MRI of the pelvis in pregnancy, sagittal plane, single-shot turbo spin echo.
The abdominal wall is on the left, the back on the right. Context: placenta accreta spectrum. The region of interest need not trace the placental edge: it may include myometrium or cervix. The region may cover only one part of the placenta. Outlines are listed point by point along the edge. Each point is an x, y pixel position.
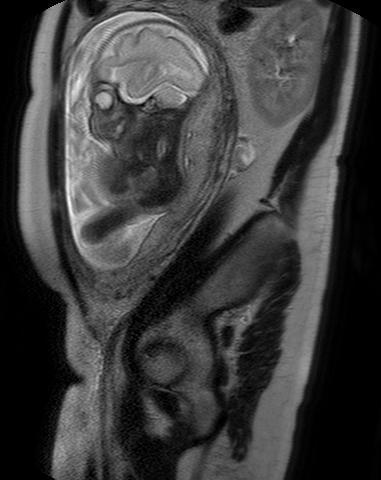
Measurements: The placenta accreta region of interest is at most about 15% as thick as it is long.
Placenta accreta region of interest: outline (216, 48) (230, 78) (236, 122) (212, 202) (177, 254) (154, 279) (131, 293) (113, 295) (108, 286) (130, 272) (148, 231) (180, 204) (186, 191) (192, 131) (213, 87).